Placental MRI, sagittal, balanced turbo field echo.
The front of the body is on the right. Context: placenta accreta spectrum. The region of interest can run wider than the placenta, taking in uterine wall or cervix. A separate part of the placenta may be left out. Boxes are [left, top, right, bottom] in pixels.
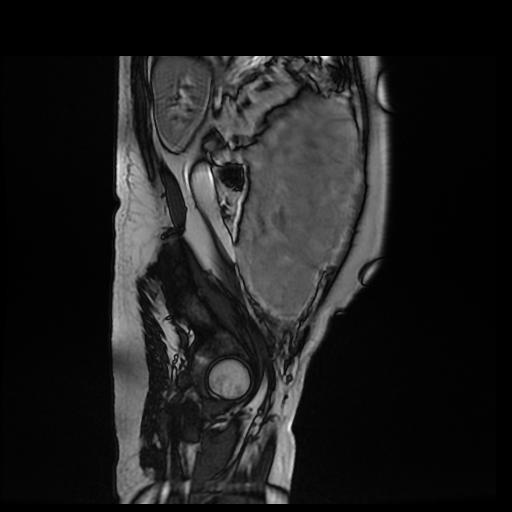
Region of interest for placenta accreta: box [236, 91, 362, 319].
- The region is at most about 50% as thick as it is long.
- It fills about 8% of the picture.